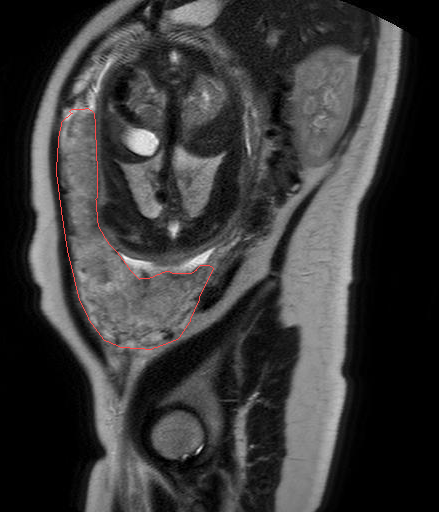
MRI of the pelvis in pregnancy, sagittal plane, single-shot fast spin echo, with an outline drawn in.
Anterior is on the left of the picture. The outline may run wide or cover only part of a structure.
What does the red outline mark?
The placenta accreta region of interest. It spans about 45% of the picture's height. It fills about 6% of the picture.